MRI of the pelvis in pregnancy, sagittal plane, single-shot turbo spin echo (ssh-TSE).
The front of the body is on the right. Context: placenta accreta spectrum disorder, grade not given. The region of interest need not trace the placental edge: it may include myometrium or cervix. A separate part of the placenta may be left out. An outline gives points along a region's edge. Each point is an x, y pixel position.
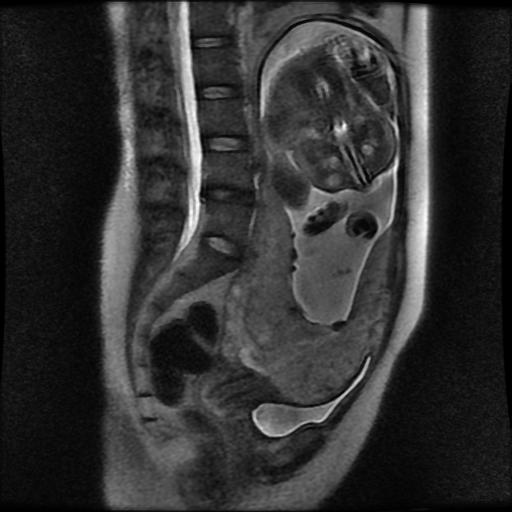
The placenta accreta region of interest fills about 8% of the picture.
{"placenta accreta region of interest": "outline 259,182 258,209 244,263 226,299 220,356 196,383 198,404 217,419 236,421 267,402 305,407 337,395 373,347 392,296 394,234 389,228 369,251 357,297 343,325 327,328 303,320 291,295 290,269 297,253 291,228 271,191"}